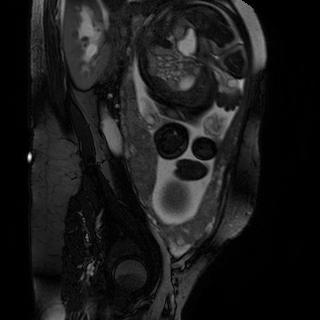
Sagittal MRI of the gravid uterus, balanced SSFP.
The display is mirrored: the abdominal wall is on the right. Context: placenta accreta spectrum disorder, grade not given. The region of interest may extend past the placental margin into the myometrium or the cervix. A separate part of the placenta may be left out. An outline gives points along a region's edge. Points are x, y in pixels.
Position of the placental region of interest: outline (129, 70) (124, 73) (121, 86) (121, 117) (128, 172) (135, 194) (164, 236) (169, 251) (178, 257) (201, 242) (213, 227) (220, 199) (222, 172) (216, 161) (200, 207) (188, 222) (178, 226) (164, 225) (157, 218) (152, 205) (156, 155) (147, 126) (137, 108).
- The region takes up about 5% of the picture's area.